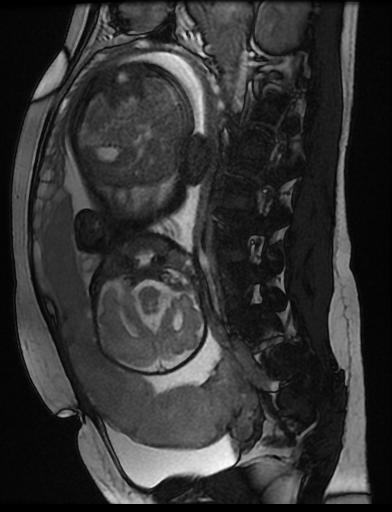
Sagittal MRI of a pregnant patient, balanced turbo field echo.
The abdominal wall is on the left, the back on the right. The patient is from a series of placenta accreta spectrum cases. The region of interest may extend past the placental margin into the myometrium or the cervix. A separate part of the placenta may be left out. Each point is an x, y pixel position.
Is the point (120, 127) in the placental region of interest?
No, it lies outside the region.
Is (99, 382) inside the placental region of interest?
Yes, it lies within the region.
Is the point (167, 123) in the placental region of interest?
No, it is outside.